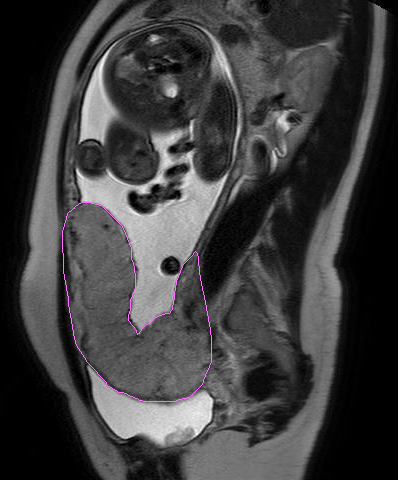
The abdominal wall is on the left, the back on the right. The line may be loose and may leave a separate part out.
MRI of the pelvis in pregnancy, sagittal plane, single-shot TSE, with an outline drawn in.
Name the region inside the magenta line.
The placental region of interest. From top to bottom the region covers roughly 40% of the picture.